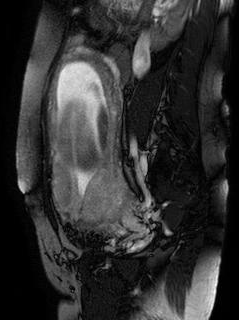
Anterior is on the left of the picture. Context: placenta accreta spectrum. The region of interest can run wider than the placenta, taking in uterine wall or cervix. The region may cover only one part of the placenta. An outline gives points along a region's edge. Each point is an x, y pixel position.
MRI of the pelvis in pregnancy, sagittal plane, BTFE (balanced gradient echo).
{"placenta accreta region of interest": "outline (107, 155) (121, 160) (127, 183) (138, 200) (136, 212) (141, 227) (107, 238) (93, 229) (84, 229) (80, 235) (66, 221) (63, 227) (60, 223) (51, 194) (51, 161) (55, 158) (74, 177) (82, 197)"}
The region spans about 25% of the picture's height.